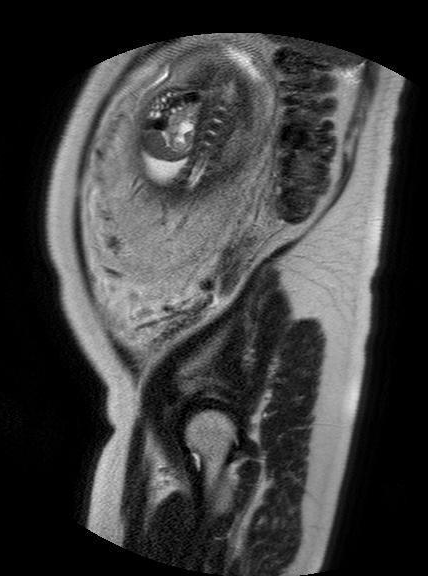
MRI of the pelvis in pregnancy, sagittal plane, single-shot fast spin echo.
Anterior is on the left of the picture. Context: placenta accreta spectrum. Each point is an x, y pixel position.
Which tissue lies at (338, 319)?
Subcutaneous fat.
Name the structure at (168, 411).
Iliopsoas muscle.
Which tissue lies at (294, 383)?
Gluteal muscle.
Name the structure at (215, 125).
Fetal limb.
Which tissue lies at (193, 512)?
Hip or thigh muscle.